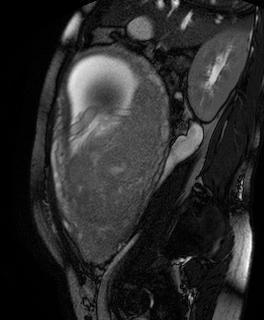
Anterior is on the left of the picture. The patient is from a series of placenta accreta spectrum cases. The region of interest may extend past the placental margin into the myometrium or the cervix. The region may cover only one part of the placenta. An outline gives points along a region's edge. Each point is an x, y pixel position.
MRI of the pelvis in pregnancy, sagittal plane.
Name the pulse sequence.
BTFE (balanced gradient echo).
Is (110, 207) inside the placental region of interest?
Yes.
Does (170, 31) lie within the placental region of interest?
No.
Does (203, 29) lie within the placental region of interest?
No, it lies outside the region.
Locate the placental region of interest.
Placental region of interest: outline 128,54 138,54 162,83 169,112 167,155 131,240 109,263 92,266 63,227 53,169 76,155 96,133 123,122 130,112 139,83.